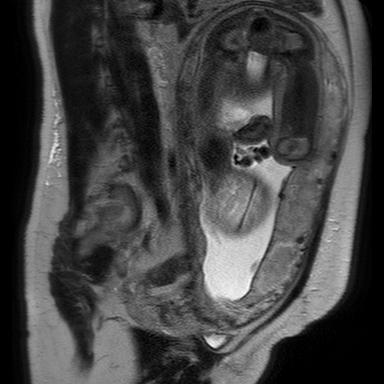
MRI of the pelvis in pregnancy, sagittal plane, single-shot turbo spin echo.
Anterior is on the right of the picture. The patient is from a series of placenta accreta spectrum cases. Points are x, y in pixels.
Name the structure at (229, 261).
Amniotic fluid.
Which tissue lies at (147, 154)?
Iliopsoas muscle.
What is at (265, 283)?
Placenta.
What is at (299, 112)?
Fetal limb.
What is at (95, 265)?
Rectum or sigmoid colon.